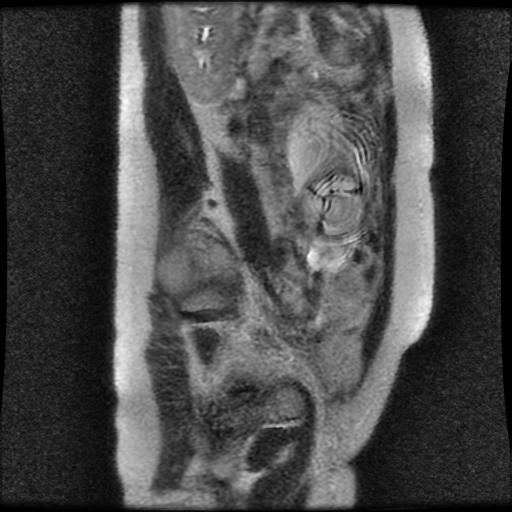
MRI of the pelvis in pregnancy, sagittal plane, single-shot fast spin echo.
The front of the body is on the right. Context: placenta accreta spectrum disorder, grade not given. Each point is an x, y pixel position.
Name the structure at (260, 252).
Iliopsoas muscle.
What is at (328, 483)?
Subcutaneous fat.
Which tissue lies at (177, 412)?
Gluteal muscle.
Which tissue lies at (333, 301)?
Placenta.
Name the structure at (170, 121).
Paraspinal muscle.